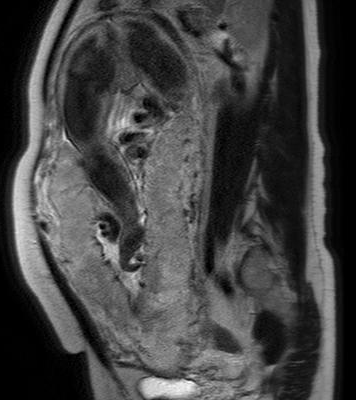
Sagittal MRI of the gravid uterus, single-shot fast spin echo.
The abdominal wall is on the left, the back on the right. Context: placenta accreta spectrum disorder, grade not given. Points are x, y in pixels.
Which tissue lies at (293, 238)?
Paraspinal muscle.
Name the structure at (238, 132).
Iliopsoas muscle.
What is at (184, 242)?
Placenta.